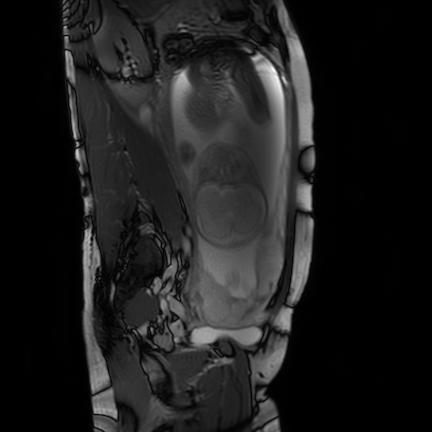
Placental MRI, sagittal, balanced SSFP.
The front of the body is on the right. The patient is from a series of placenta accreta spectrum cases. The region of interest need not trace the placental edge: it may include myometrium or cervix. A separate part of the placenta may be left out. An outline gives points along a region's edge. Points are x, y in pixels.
Position of the region of interest for placenta accreta: outline 272,217 257,254 257,289 250,297 233,298 216,285 211,275 202,267 198,252 182,289 190,330 201,324 216,328 238,328 256,324 274,293 281,273 281,233.
The region fills about 3% of the picture.